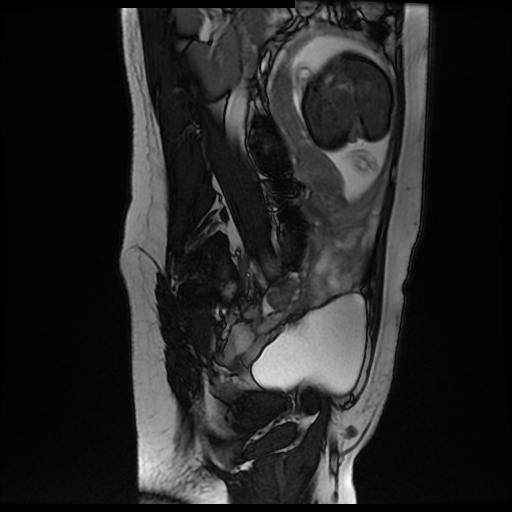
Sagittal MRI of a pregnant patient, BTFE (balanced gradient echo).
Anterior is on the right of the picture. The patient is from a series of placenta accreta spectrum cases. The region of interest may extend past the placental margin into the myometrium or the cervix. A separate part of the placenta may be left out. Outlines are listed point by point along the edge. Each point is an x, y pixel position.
Position of the placenta accreta region of interest: outline (281, 49) (269, 79) (270, 110) (284, 133) (295, 169) (309, 188) (302, 211) (322, 234) (338, 239) (350, 234) (358, 221) (355, 212) (341, 200) (334, 165) (310, 142) (299, 124) (291, 104) (290, 58).
- From top to bottom the region covers roughly 35% of the picture.